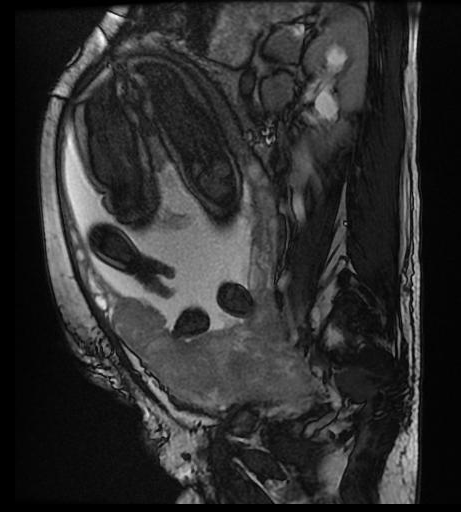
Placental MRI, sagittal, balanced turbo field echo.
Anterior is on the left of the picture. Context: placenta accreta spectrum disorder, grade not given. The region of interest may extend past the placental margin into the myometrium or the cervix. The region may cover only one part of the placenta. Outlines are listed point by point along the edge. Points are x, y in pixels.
Position of the placental region of interest: outline 275,276 304,362 333,395 297,414 273,415 254,397 203,414 176,408 112,323 112,306 127,294 159,312 177,338 238,327 256,312 257,294.
Measurements: The region fills about 7% of the picture.